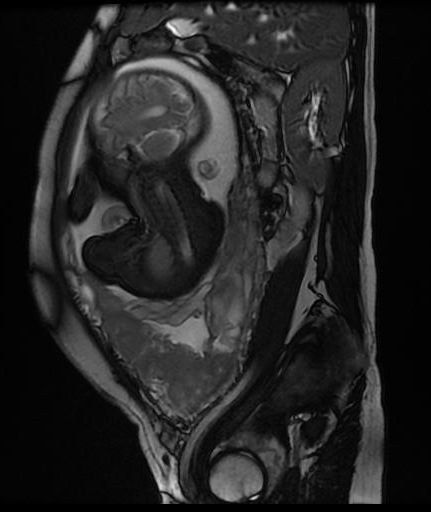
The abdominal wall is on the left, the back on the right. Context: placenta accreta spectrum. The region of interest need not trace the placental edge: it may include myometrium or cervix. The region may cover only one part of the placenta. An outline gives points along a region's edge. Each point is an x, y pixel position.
MRI of the pelvis in pregnancy, sagittal plane, balanced turbo field echo.
Placenta accreta region of interest: outline (245, 155) (266, 259) (259, 307) (235, 377) (182, 422) (149, 399) (103, 341) (73, 293) (75, 269) (114, 294) (124, 314) (150, 333) (204, 355) (209, 295) (228, 241) (229, 190).
The region spans about 50% of the picture's height.